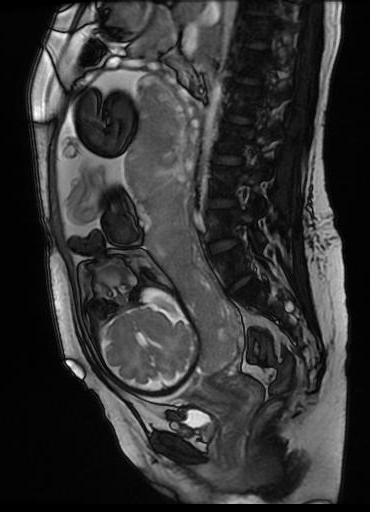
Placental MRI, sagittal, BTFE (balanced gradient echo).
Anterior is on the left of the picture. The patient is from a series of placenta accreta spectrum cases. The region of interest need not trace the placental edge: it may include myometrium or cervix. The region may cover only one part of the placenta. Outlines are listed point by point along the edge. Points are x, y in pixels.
Region of interest for placenta accreta: outline (158, 69) (179, 80) (196, 98) (199, 136) (194, 225) (201, 249) (241, 319) (244, 349) (240, 371) (260, 380) (257, 409) (236, 425) (193, 409) (176, 396) (202, 377) (196, 368) (200, 327) (171, 273) (147, 245) (150, 227) (127, 180) (127, 156) (143, 116) (139, 83).
From top to bottom the region covers roughly 70% of the picture.